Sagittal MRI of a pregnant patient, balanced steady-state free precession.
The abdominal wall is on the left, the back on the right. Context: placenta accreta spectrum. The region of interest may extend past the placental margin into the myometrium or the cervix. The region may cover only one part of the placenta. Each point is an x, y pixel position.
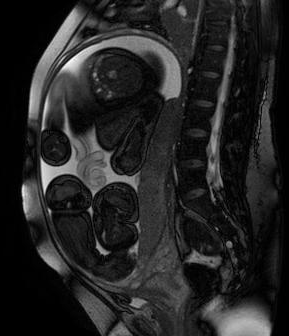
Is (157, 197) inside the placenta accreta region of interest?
Yes, it is inside.
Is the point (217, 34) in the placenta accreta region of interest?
No, it lies outside the region.
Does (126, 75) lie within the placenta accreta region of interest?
No, it lies outside the region.